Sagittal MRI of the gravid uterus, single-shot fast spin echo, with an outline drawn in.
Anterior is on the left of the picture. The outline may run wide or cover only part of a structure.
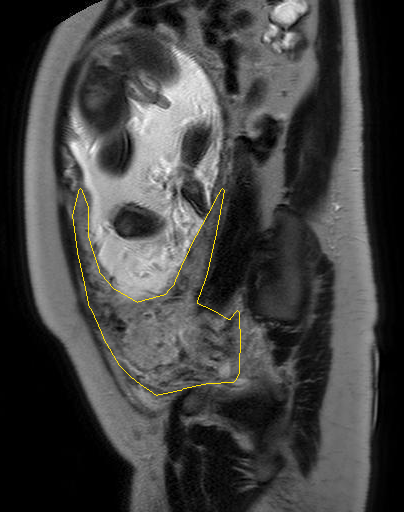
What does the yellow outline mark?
The placental region of interest. It spans about 40% of the picture's height.